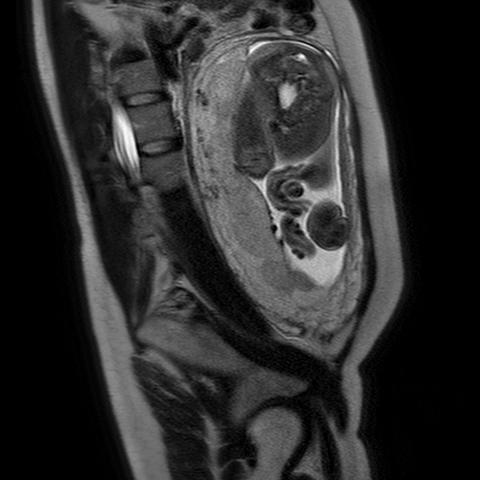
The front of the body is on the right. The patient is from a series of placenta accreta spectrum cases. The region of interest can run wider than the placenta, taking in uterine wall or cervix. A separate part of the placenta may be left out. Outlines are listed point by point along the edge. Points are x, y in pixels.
Placental MRI, sagittal, single-shot turbo spin echo (ssh-TSE).
{"placenta accreta region of interest": "outline 250,31 225,38 205,55 192,79 186,102 190,161 219,248 248,298 276,330 291,338 317,338 331,334 332,300 285,268 261,193 228,154 228,125"}
The region spans about 65% of the picture's height. It fills about 7% of the picture.